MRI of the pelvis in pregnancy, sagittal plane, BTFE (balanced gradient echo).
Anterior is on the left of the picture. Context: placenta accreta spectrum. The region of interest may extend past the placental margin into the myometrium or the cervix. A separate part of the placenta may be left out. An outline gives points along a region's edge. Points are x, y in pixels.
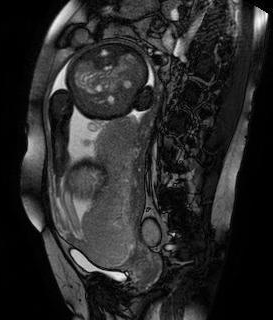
Region of interest for placenta accreta: outline (148, 113) (152, 122) (145, 149) (138, 232) (139, 242) (159, 259) (153, 280) (141, 283) (125, 271) (93, 262) (68, 236) (76, 240) (85, 237) (83, 217) (109, 184) (109, 174) (97, 152) (99, 133) (110, 120) (133, 117) (137, 123).
The region is at most about 35% as thick as it is long. It fills about 9% of the picture.